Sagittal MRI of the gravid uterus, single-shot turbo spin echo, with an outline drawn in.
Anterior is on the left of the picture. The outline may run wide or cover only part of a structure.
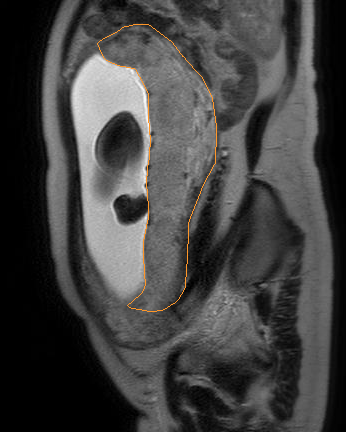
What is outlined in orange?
The placental region of interest. From top to bottom the region covers roughly 65% of the picture.